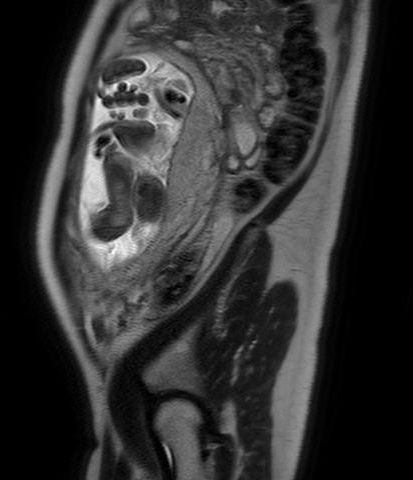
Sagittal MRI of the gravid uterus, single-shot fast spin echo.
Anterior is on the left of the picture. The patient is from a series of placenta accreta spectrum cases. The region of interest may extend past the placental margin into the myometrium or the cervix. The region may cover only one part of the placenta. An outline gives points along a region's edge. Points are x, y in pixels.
Measurements: The placental region of interest spans about 50% of the picture's height.
Position of the placental region of interest: outline 165,45 200,63 218,102 225,149 201,226 138,285 129,271 166,223 171,158 196,95 190,74 162,56 159,47.